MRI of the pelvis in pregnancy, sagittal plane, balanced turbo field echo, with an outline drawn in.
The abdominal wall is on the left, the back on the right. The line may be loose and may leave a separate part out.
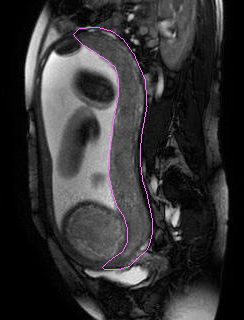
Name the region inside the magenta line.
The placenta accreta region of interest. From top to bottom the region covers roughly 75% of the picture.